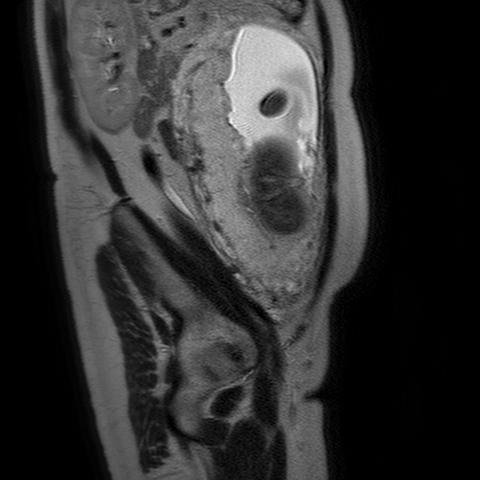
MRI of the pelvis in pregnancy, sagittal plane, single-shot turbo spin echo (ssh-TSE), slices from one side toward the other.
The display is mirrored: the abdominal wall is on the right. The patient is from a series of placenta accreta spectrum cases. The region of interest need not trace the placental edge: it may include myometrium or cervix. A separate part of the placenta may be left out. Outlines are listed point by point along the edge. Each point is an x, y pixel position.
Image 1: placental region of interest, outline 227,26 203,34 183,58 171,91 172,129 215,249 236,282 262,305 285,305 313,283 320,256 319,158 309,220 298,233 275,235 248,214 236,176 242,144 228,124 220,86 234,35.
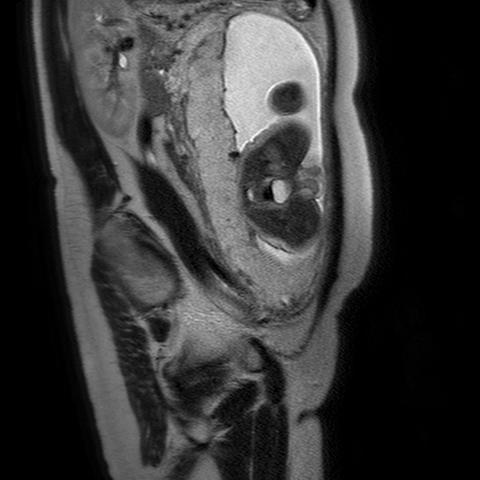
Image 2: region of interest, outline 224,10 191,26 175,49 166,76 174,153 227,268 261,311 285,316 307,304 323,242 291,267 249,244 233,197 233,137 220,101.
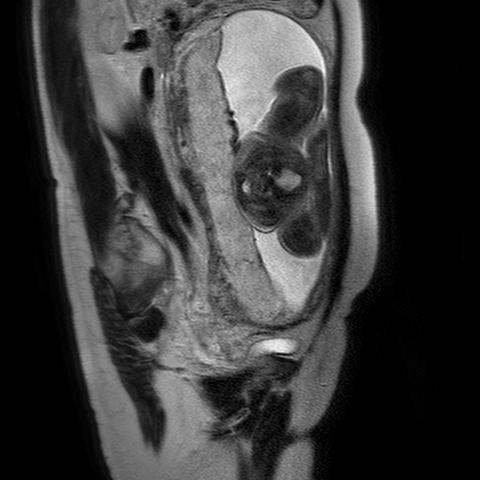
Image 3: region of interest, outline 207,15 181,35 165,66 171,118 204,225 212,306 225,321 272,330 285,327 286,316 269,288 251,230 228,195 229,122 214,69 215,24.
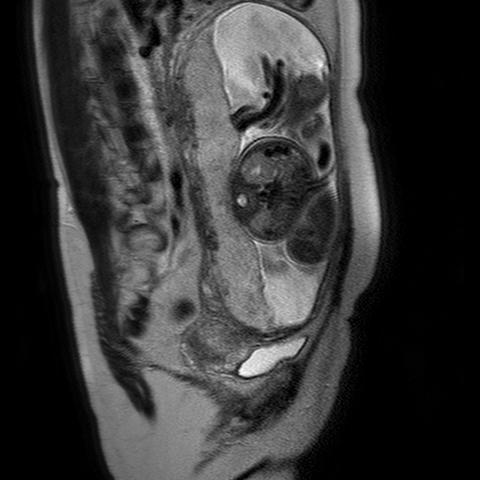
Image 4: region of interest, outline 208,16 182,39 173,75 177,123 205,257 204,310 197,319 189,320 185,349 194,365 230,367 269,332 271,314 263,301 252,243 221,206 237,135 229,124 229,106 209,36.
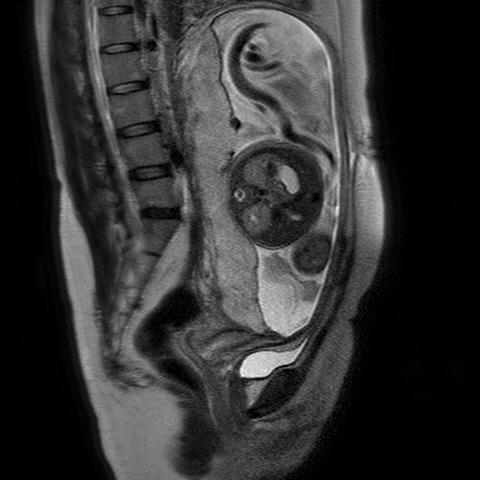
Image 5: region of interest, outline 209,22 197,23 175,44 171,74 201,233 202,297 209,311 207,317 190,322 180,336 185,350 206,364 262,350 279,340 263,330 251,248 222,203 233,127.
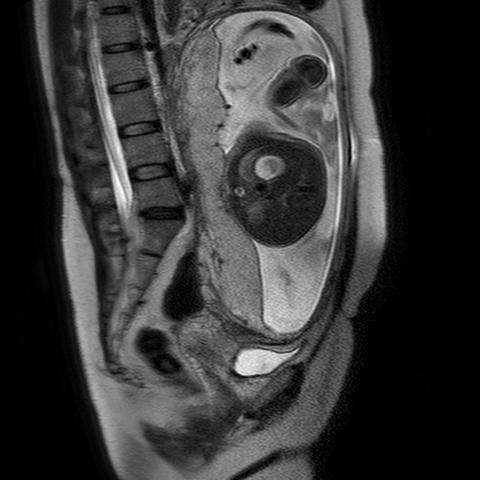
Image 6: region of interest, outline 209,19 186,39 177,66 174,122 194,195 205,302 204,311 187,319 180,333 187,347 208,356 275,341 260,318 257,249 219,197 225,154 214,131 224,108.
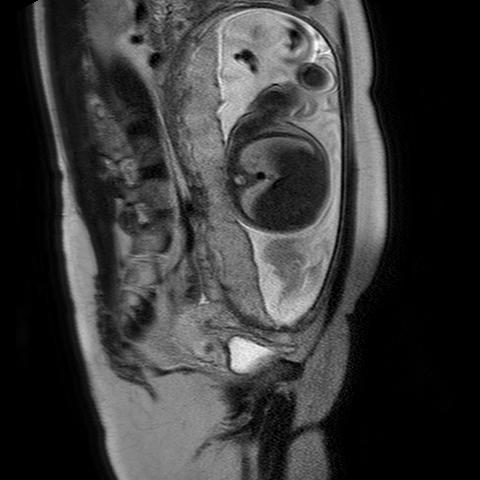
Image 7: region of interest, outline 213,13 192,29 175,55 165,92 171,137 195,203 197,254 210,299 197,304 197,318 212,332 242,327 270,341 273,330 262,309 250,244 221,178.
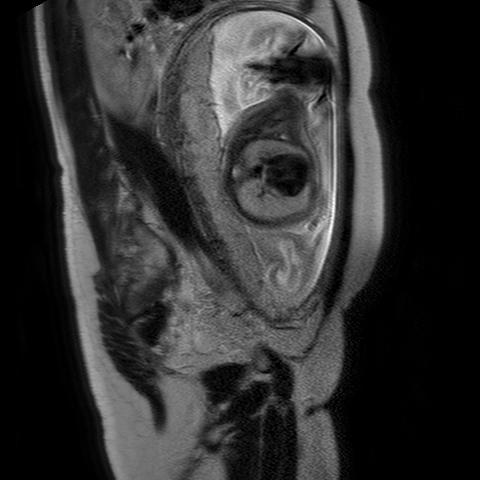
Image 8: region of interest, outline 202,22 183,41 165,80 163,132 239,300 266,319 284,324 265,290 251,244 218,196 220,143 208,100 204,68 208,44.
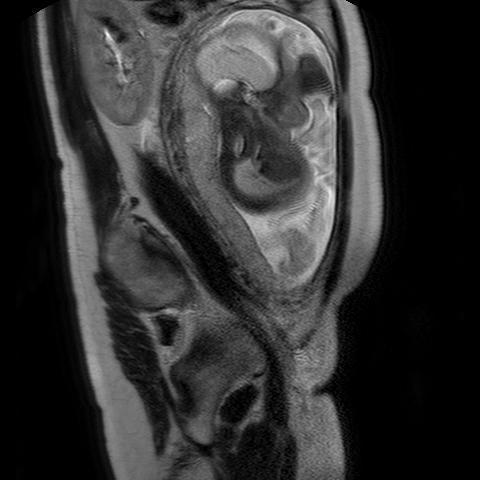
Image 9: region of interest, outline 192,31 170,61 161,107 161,127 175,179 222,247 233,277 244,292 277,307 264,254 244,219 212,180 212,118 193,64.
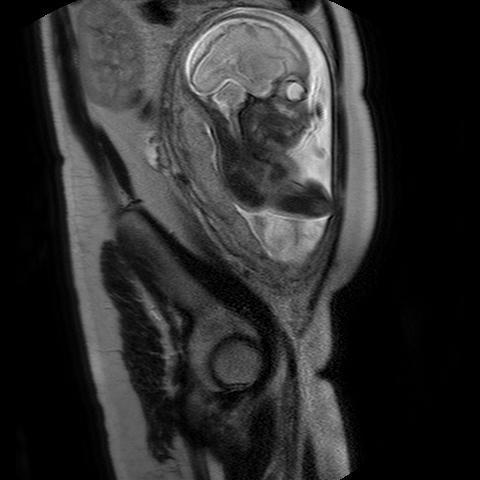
Image 10: region of interest, outline 171,62 163,84 164,140 178,183 236,259 267,282 286,284 254,243 212,171 213,143 175,86.